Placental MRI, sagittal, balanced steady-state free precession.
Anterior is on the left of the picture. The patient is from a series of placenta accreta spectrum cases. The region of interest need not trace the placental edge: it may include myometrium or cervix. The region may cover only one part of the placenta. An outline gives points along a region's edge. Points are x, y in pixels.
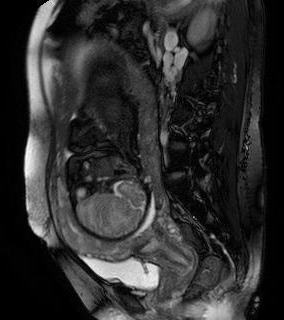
The placenta accreta region of interest takes up about 7% of the picture's area.
Placenta accreta region of interest: outline 131,62 157,92 157,141 162,185 181,241 190,247 193,254 189,264 183,269 133,252 115,260 77,253 68,244 57,219 53,181 62,160 62,179 67,204 77,227 90,237 108,242 129,241 140,236 152,222 156,203 140,136 142,110 129,82.